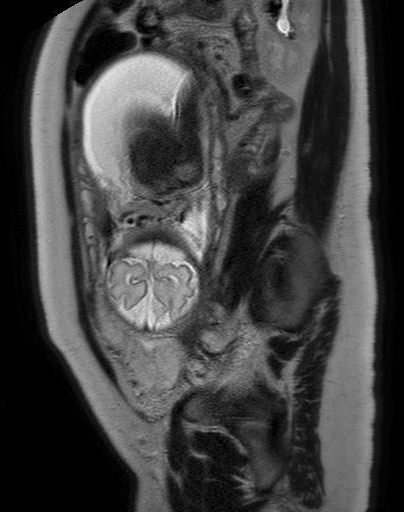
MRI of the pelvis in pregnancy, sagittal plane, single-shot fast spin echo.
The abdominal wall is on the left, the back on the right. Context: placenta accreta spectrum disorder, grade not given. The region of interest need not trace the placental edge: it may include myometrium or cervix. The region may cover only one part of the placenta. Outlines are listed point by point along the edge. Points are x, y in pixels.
From top to bottom the placenta accreta region of interest covers roughly 20% of the picture. At its thickest the region measures about 35% of its long extent.
Position of the placenta accreta region of interest: outline 97,289 120,323 150,349 178,340 185,359 176,383 169,388 139,390 105,339 96,310.